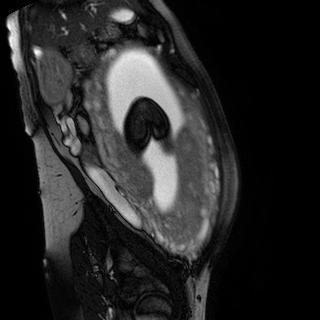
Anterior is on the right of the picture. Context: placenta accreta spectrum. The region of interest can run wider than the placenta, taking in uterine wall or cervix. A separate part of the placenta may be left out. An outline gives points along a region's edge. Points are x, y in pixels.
Sagittal MRI of a pregnant patient, BTFE (balanced gradient echo).
- The placental region of interest takes up about 8% of the picture's area.
Position of the placental region of interest: outline 192,124 185,124 178,131 179,190 175,206 169,213 161,213 155,207 150,187 150,170 120,142 115,132 103,131 98,140 102,158 119,189 139,212 142,227 163,251 179,259 192,259 204,246 214,226 222,197 216,155 210,140.